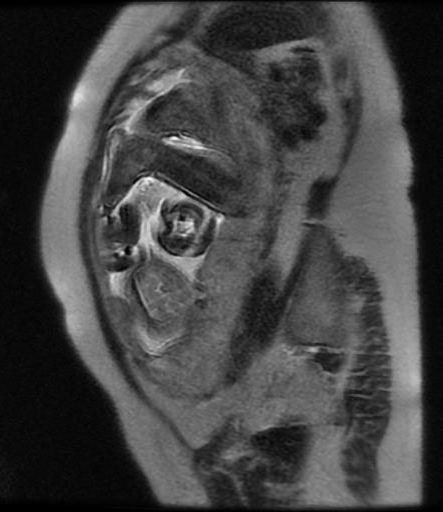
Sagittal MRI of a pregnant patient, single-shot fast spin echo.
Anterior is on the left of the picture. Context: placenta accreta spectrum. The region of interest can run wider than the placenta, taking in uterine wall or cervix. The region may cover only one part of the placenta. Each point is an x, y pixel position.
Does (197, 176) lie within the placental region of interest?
No, it lies outside the region.
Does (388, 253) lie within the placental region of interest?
No, it lies outside the region.
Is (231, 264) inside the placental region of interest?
Yes.